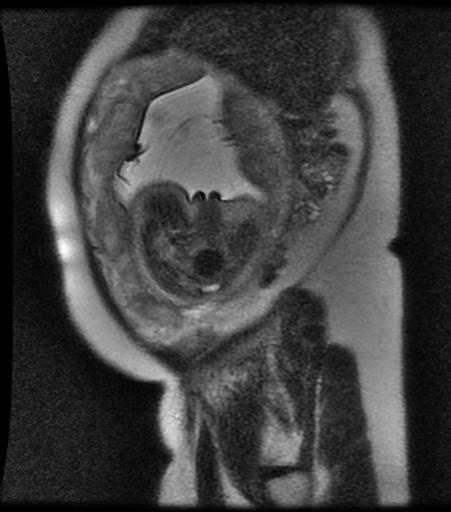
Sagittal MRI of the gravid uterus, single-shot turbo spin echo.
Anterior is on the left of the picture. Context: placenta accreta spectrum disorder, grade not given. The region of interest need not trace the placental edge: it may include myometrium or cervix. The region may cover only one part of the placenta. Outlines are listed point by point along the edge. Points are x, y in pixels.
Placenta accreta region of interest: outline 160,53 202,57 256,96 280,128 292,193 287,233 279,241 265,195 240,166 243,151 227,125 225,91 212,71 149,100 109,186 135,275 187,320 166,348 120,316 85,224 77,156 82,116 107,72 139,55.
The region is at most about 20% as thick as it is long. It spans about 60% of the picture's height.